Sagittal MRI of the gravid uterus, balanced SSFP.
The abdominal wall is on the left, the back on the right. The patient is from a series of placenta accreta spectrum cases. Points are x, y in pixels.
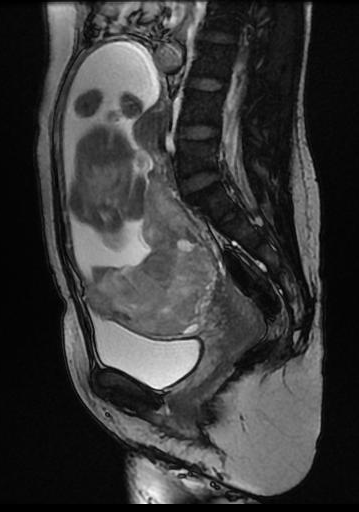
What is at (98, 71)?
Amniotic fluid.
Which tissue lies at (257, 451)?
Subcutaneous fat.
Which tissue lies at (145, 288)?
Placenta.
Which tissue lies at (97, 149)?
Fetal trunk.
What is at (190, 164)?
Maternal vertebral body.